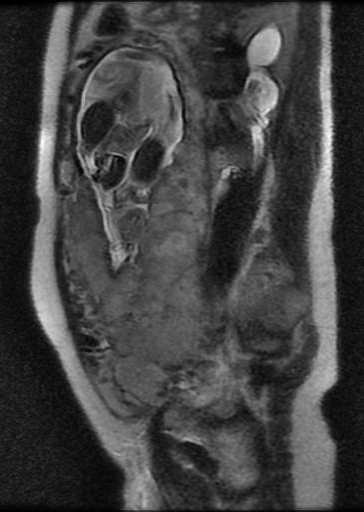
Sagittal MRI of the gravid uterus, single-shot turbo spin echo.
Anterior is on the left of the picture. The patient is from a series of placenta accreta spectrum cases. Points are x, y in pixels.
Position of the maternal bowel: (226, 53).
Position of the amniotic fluid: (117, 74).
Position of the paraspinal muscle: (288, 217).
Position of the placenta: (144, 276).
Position of the gluteal muscle: (273, 460).